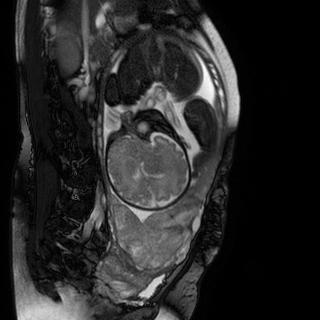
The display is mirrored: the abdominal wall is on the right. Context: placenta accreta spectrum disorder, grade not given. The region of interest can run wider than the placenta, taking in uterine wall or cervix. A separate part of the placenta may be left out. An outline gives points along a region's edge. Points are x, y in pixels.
Sagittal MRI of the gravid uterus.
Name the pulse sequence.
Balanced SSFP.
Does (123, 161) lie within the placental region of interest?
No, it is outside.
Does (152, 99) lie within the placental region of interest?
No.
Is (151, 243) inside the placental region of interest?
Yes, it lies within the region.
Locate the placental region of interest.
Placental region of interest: outline (219, 157) (205, 163) (198, 181) (176, 206) (153, 215) (141, 226) (107, 193) (109, 231) (128, 269) (141, 276) (153, 276) (183, 259) (198, 228).